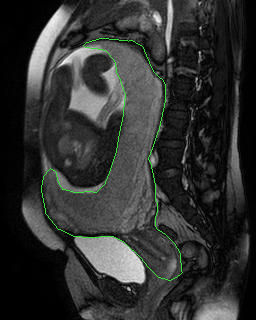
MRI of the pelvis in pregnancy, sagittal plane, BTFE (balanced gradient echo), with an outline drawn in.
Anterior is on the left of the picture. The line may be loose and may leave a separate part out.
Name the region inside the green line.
The placenta accreta region of interest. At its thickest the region measures about 25% of its long extent. It fills about 14% of the picture.